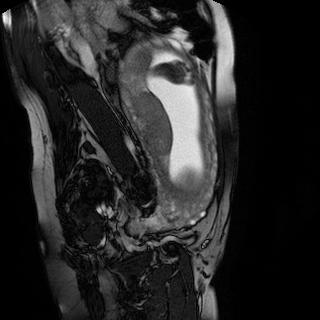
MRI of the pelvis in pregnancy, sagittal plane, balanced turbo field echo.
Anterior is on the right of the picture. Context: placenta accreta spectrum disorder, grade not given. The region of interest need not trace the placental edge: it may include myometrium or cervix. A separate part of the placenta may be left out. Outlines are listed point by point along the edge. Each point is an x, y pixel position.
Placental region of interest: outline 145,42 133,48 123,58 120,88 122,111 135,129 145,154 156,165 164,166 170,140 169,126 161,102 144,85 148,58.
From top to bottom the region covers roughly 40% of the picture.